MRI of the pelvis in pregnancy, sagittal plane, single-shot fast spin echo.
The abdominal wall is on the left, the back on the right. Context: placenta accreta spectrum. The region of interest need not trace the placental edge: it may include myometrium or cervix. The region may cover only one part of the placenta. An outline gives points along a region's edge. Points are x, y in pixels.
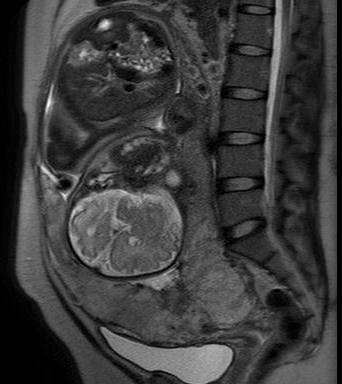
From top to bottom the placenta accreta region of interest covers roughly 60% of the picture.
Position of the placenta accreta region of interest: outline 207,118 203,133 217,228 225,249 246,267 256,304 272,323 271,334 257,343 179,345 147,340 123,324 99,321 69,290 48,253 39,166 62,197 59,222 64,249 81,270 103,282 154,290 176,282 193,190 185,164 185,139.